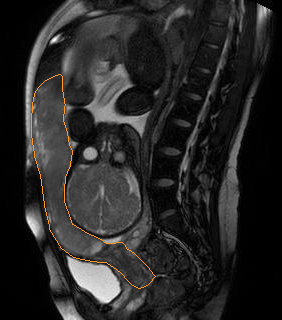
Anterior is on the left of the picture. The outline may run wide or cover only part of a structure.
Sagittal MRI of the gravid uterus, balanced SSFP, with an outline drawn in.
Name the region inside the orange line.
The placental region of interest. It is at most about 15% as thick as it is long. From top to bottom the region covers roughly 65% of the picture.